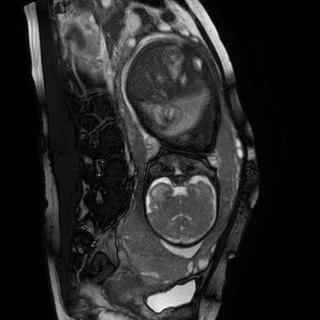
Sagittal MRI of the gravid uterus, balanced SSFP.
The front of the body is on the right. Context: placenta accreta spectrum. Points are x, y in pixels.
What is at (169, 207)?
Fetal brain.
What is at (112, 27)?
Maternal bowel.
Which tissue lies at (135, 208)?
Placenta.
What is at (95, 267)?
Rectum or sigmoid colon.
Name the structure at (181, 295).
Maternal bladder.